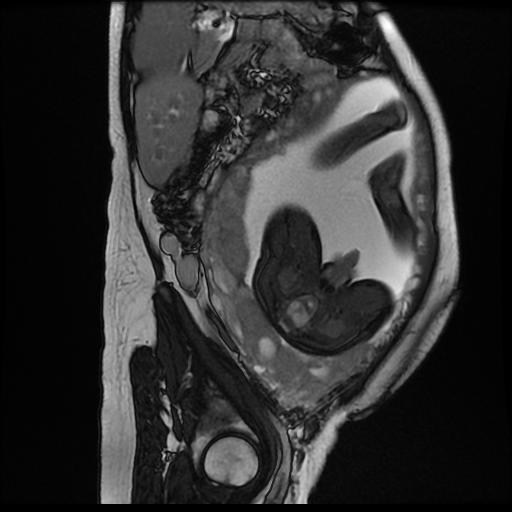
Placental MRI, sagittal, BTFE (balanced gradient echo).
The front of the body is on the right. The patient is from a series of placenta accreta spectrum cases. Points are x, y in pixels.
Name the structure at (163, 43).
Maternal liver.
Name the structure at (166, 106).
Maternal kidney.
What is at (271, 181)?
Amniotic fluid.
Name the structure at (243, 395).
Iliopsoas muscle.
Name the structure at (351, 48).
Maternal bowel.